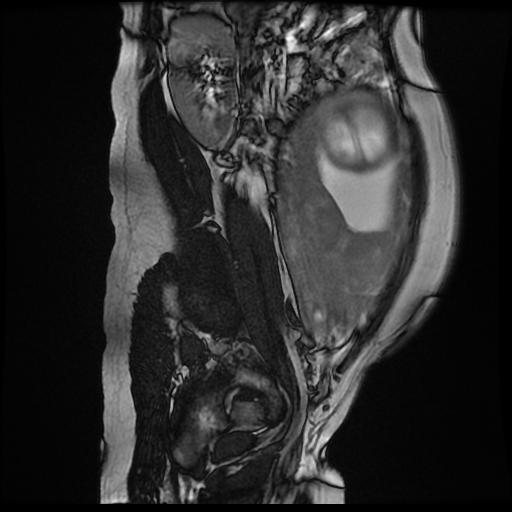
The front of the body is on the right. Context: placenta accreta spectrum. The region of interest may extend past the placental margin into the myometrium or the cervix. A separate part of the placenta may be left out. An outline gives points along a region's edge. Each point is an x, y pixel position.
MRI of the pelvis in pregnancy, sagittal plane, balanced SSFP.
- The placental region of interest spans about 45% of the picture's height.
- It takes up about 6% of the picture's area.
Placental region of interest: outline (320, 104) (282, 144) (273, 217) (308, 315) (346, 328) (362, 321) (401, 250) (409, 222) (410, 151) (393, 190) (395, 220) (378, 230) (348, 230) (319, 184) (313, 134).